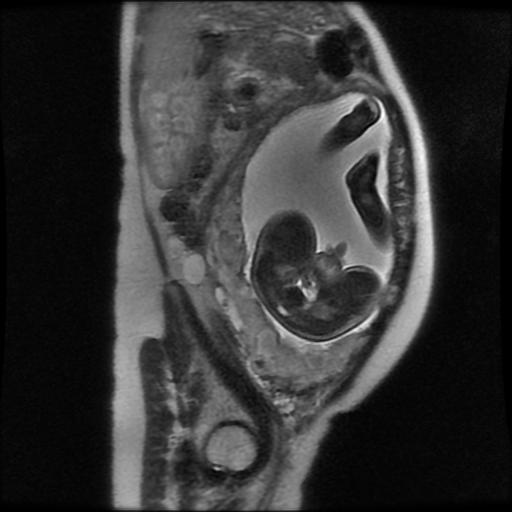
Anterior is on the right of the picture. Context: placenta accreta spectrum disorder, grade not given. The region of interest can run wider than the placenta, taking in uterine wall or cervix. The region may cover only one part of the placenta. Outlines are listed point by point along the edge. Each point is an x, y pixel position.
Sagittal MRI of the gravid uterus.
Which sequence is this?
Single-shot turbo spin echo.
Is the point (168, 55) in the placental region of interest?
No.
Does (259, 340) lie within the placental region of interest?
Yes, it is inside.
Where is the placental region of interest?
Placental region of interest: outline 238,165 221,189 212,228 214,271 227,314 262,383 306,405 321,400 343,380 368,332 347,336 330,349 309,345 290,350 280,343 242,271 245,250 236,195.